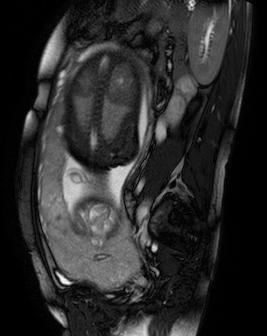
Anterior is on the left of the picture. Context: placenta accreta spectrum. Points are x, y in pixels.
Placental MRI, sagittal, balanced SSFP.
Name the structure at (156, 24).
Maternal bowel.
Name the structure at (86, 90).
Fetal trunk.
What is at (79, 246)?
Placenta.